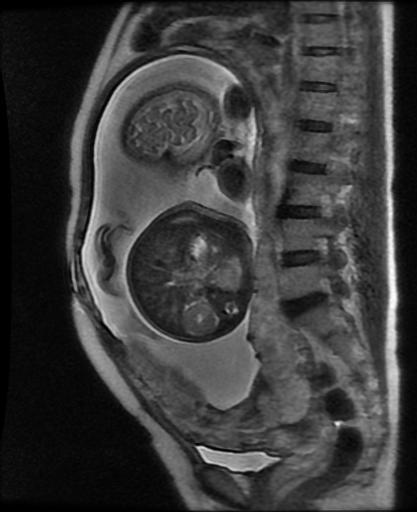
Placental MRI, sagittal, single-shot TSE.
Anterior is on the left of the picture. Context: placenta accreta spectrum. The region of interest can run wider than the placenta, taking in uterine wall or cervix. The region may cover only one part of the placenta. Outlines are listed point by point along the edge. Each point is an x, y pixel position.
Position of the placental region of interest: outline 260,138 266,138 263,231 277,308 289,330 308,349 308,376 335,427 332,440 309,450 223,452 186,440 163,417 120,347 121,341 138,341 159,366 173,368 214,410 238,412 249,398 263,366 251,334 259,248 253,161.
The region spans about 60% of the picture's height. It takes up about 8% of the picture's area.